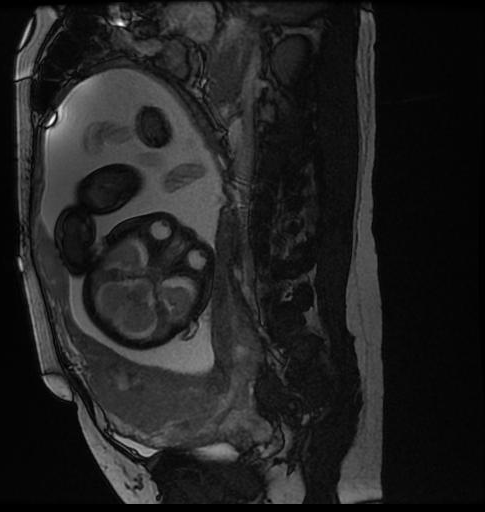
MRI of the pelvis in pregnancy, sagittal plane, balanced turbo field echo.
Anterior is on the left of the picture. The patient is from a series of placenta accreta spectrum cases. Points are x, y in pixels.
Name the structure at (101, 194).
Fetal limb.
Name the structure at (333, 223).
Paraspinal muscle.
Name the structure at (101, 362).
Placenta.
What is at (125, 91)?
Amniotic fluid.
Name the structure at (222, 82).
Maternal bowel.